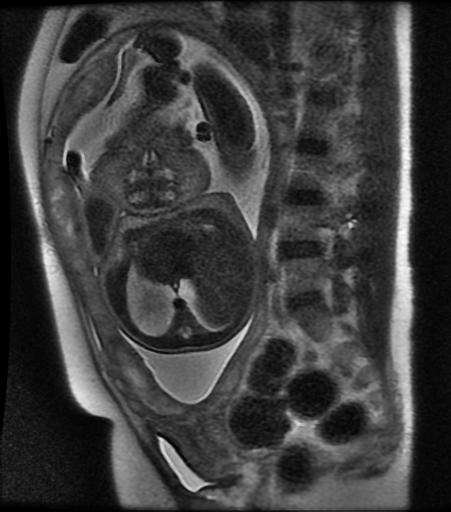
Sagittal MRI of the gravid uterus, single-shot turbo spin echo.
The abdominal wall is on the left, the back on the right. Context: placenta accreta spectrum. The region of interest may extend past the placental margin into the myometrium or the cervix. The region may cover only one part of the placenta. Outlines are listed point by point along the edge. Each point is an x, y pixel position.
Position of the placental region of interest: outline 112,40 114,70 108,83 102,95 70,125 62,146 62,165 73,190 85,254 99,294 120,337 133,347 151,377 164,391 182,403 200,404 235,382 223,415 223,424 241,458 242,469 232,476 200,475 191,467 182,450 145,421 124,398 93,343 83,300 57,240 47,206 45,153 56,109 77,68.
Measurements: The region takes up about 7% of the picture's area.